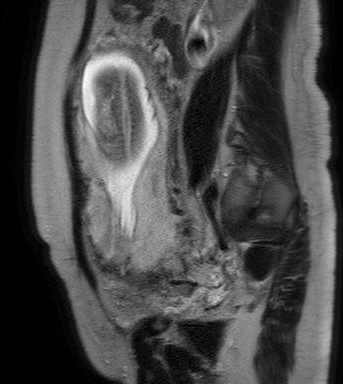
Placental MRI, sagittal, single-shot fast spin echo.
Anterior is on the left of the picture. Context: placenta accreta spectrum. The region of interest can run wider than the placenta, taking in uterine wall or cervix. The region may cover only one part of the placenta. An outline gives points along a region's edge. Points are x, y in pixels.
- The placenta accreta region of interest fills about 9% of the picture.
Placenta accreta region of interest: outline 154,83 170,89 174,101 177,169 197,206 201,243 187,270 171,284 136,286 102,272 94,259 86,235 76,112 77,104 91,133 111,222 130,239 138,212 132,200 135,186 162,134.